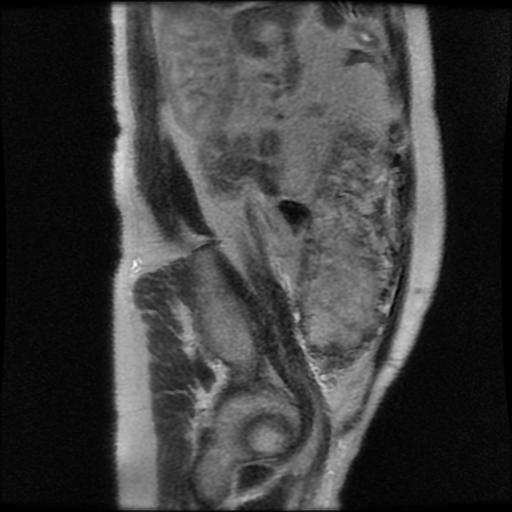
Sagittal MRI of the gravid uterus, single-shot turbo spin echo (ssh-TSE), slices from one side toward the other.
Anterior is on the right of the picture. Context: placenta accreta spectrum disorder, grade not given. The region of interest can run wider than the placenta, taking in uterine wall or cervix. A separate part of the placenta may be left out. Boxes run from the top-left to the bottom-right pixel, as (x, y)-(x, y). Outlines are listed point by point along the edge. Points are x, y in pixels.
Image 1: placenta accreta region of interest, box (300, 181)-(390, 364).
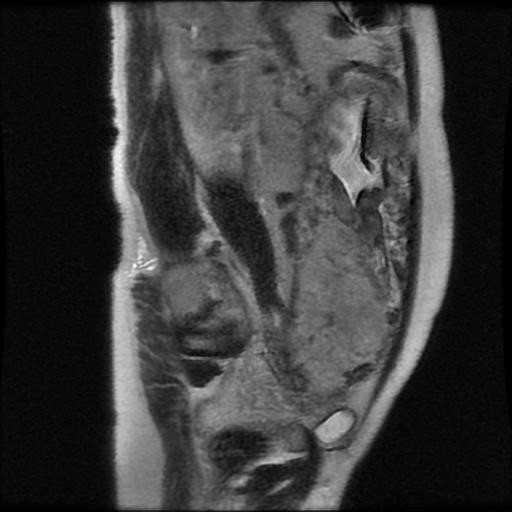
Image 2: region of interest, outline (312, 142) (284, 350) (286, 376) (300, 396) (328, 398) (370, 369) (390, 340) (398, 306) (372, 269) (346, 192).
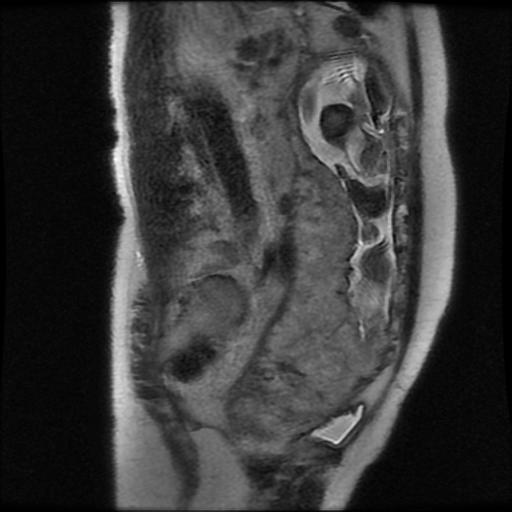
Image 3: region of interest, outline (298, 149) (289, 290) (229, 409) (235, 434) (272, 449) (327, 420) (389, 356) (382, 326) (360, 336) (352, 326) (346, 277) (358, 229) (351, 204) (334, 175).
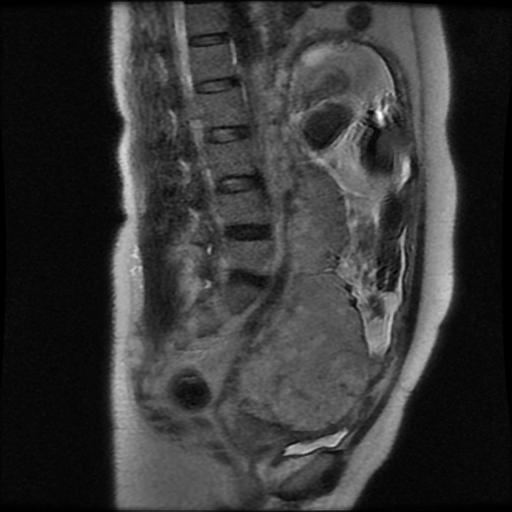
Image 4: region of interest, outline (304, 162) (293, 162) (291, 261) (282, 297) (242, 358) (222, 410) (247, 453) (341, 428) (382, 371) (383, 362) (365, 349) (355, 301) (332, 271) (344, 241) (344, 200) (330, 170).
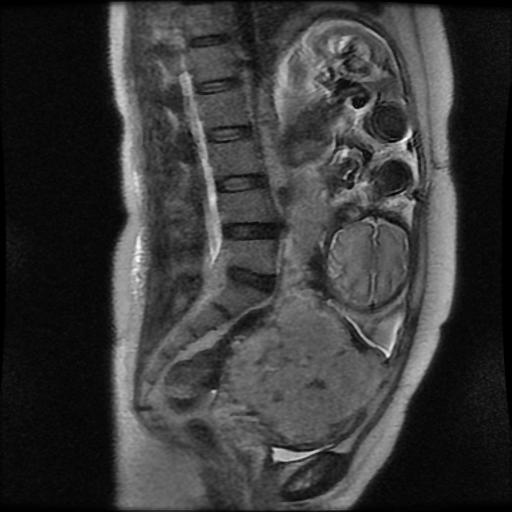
Image 5: region of interest, outline (303, 168) (291, 170) (291, 223) (280, 253) (280, 282) (268, 312) (228, 363) (214, 417) (250, 444) (311, 450) (356, 428) (387, 366) (312, 285) (308, 271) (322, 235) (322, 202) (315, 176).
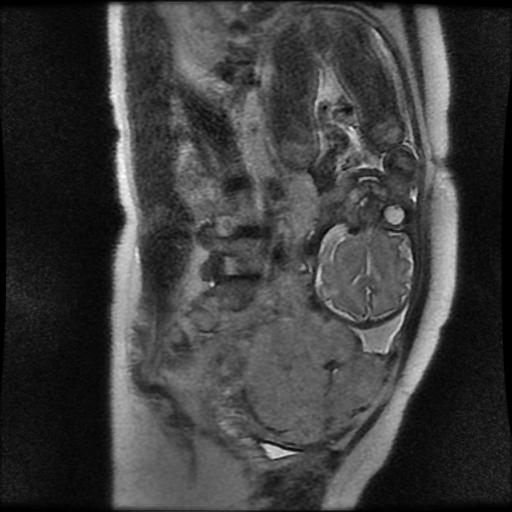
Image 6: region of interest, outline (299, 171) (290, 187) (289, 239) (275, 276) (242, 322) (228, 330) (214, 376) (251, 434) (311, 448) (357, 421) (392, 356) (359, 351) (357, 338) (319, 314) (309, 297) (299, 276) (300, 256) (318, 197).
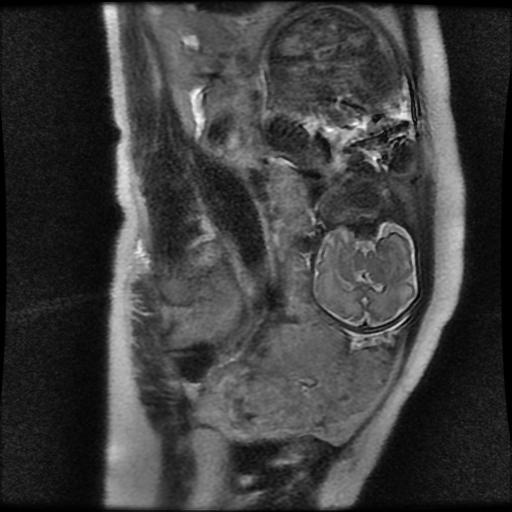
Image 7: region of interest, outline (267, 161) (263, 208) (276, 276) (269, 304) (240, 355) (199, 394) (196, 415) (233, 434) (308, 430) (341, 437) (377, 409) (395, 351) (350, 355) (339, 334) (312, 311) (305, 204) (293, 173).
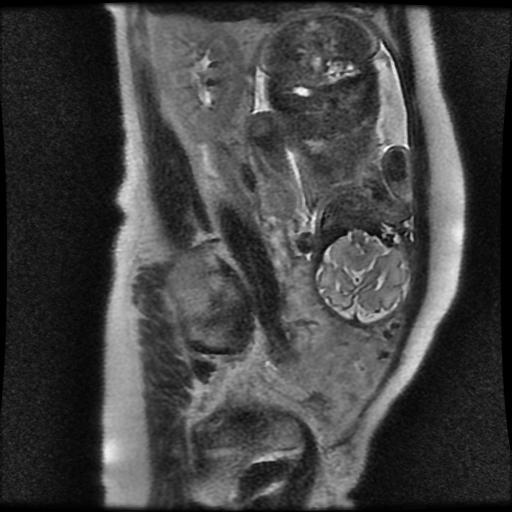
Image 8: region of interest, outline (263, 160) (255, 161) (265, 236) (276, 265) (290, 335) (283, 381) (302, 401) (340, 413) (357, 402) (383, 367) (398, 332) (357, 333) (332, 321) (312, 291) (304, 263) (294, 248) (294, 188).
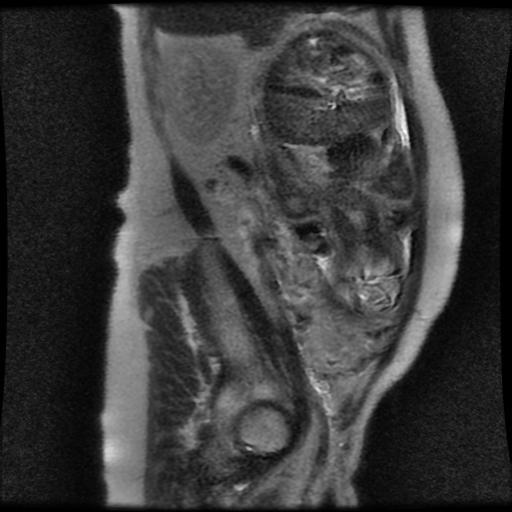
Image 9: region of interest, outline (264, 201) (287, 313) (314, 372) (332, 379) (364, 365) (384, 350) (391, 327) (330, 296) (309, 255).
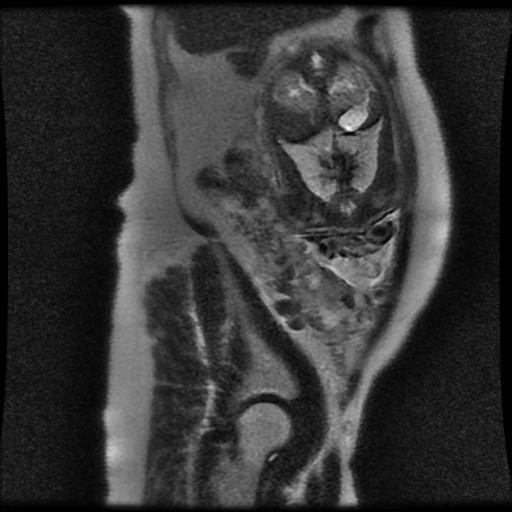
Image 10: region of interest, outline (265, 219) (259, 227) (279, 276) (309, 317) (333, 328) (374, 300) (299, 253).